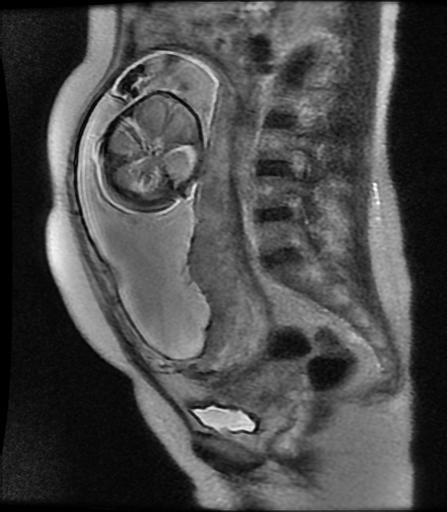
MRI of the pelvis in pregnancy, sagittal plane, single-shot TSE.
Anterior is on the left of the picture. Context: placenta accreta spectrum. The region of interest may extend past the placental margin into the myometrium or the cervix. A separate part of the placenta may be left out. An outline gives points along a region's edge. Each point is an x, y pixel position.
Position of the region of interest for placenta accreta: outline (225, 80) (235, 94) (238, 216) (246, 256) (268, 309) (268, 334) (272, 335) (259, 359) (232, 384) (208, 386) (187, 369) (160, 363) (138, 350) (134, 335) (161, 355) (177, 360) (198, 360) (210, 340) (212, 295) (196, 273) (193, 247) (204, 169).
Measurements: The region fills about 6% of the picture. At its thickest the region measures about 20% of its long extent.